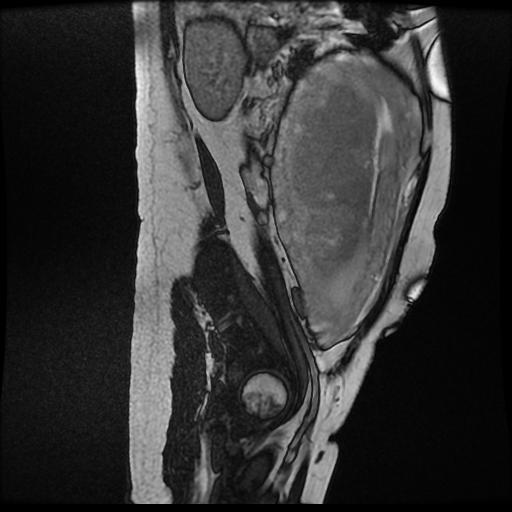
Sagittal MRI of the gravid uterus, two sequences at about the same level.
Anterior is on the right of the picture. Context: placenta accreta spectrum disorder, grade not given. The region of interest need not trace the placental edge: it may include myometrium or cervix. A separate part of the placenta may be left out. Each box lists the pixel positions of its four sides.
Image 1, balanced SSFP: region of interest for placenta accreta, box left=271, top=49, right=428, bottom=348.
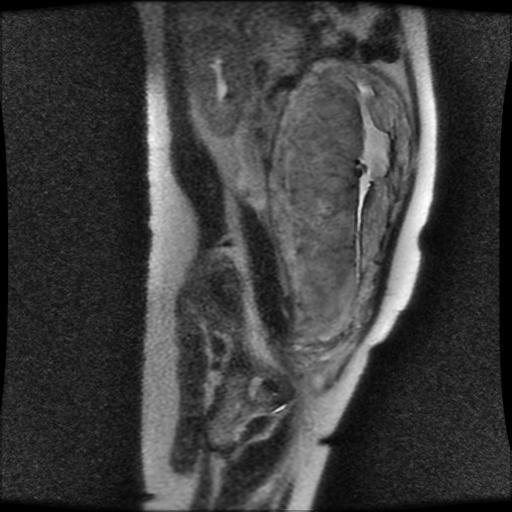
Image 2, single-shot TSE: region of interest, box left=269, top=58, right=412, bottom=348.